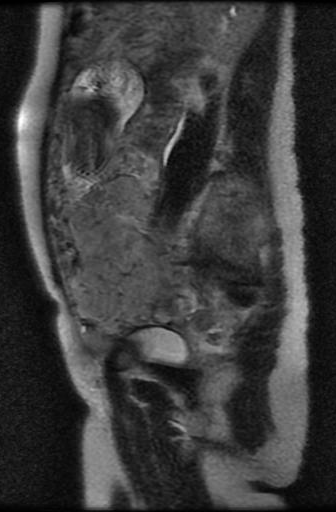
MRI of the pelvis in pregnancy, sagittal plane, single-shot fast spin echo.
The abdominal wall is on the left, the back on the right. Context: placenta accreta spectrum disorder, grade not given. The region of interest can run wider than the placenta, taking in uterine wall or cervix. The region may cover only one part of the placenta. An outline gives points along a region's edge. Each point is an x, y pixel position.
- The placental region of interest is at most about 55% as thick as it is long.
Placental region of interest: outline 113,177 143,191 156,241 187,268 195,294 192,327 142,323 110,335 79,317 42,215 72,206.